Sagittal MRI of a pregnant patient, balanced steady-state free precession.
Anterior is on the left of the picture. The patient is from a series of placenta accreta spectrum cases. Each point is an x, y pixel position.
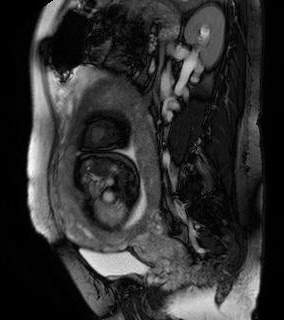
Position of the maternal bowel: (109, 20), (135, 40) and (67, 47).
Position of the maternal kidney: (211, 21).
Position of the placenta: (152, 196) and (153, 239).
Position of the maternal bladder: (112, 266).
Position of the subcutaneous fat: (199, 300).